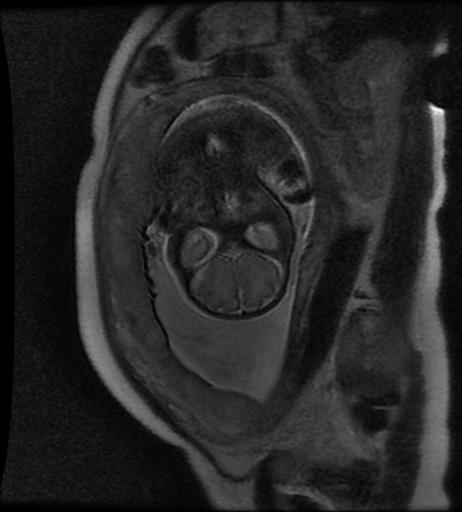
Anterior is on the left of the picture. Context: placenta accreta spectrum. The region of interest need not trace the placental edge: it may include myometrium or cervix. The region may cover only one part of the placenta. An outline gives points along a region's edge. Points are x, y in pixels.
Sagittal MRI of the gravid uterus, single-shot turbo spin echo (ssh-TSE).
Position of the placental region of interest: outline (107, 174) (134, 227) (155, 321) (171, 361) (188, 381) (221, 395) (265, 404) (251, 434) (225, 442) (197, 432) (134, 365) (114, 316) (104, 226).
From top to bottom the region covers roughly 50% of the picture. It takes up about 4% of the picture's area.